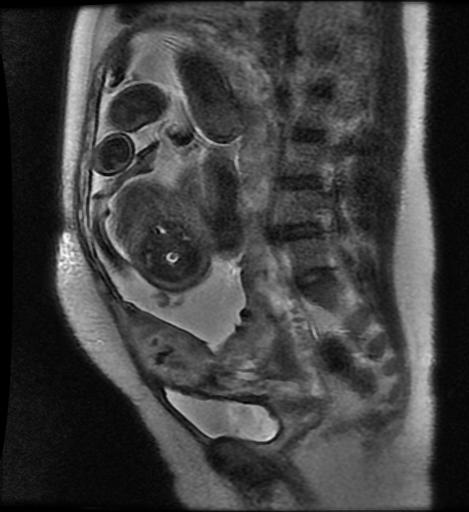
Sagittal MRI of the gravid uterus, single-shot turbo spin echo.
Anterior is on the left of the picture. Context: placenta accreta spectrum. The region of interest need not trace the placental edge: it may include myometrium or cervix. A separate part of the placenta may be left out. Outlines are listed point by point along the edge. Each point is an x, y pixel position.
{"region of interest for placenta accreta": "outline 226,48 249,53 279,99 271,238 284,285 316,355 316,394 206,395 165,384 141,361 123,305 178,328 214,354 243,318 249,297 240,125 230,72 219,50"}
The region takes up about 9% of the picture's area. It spans about 70% of the picture's height.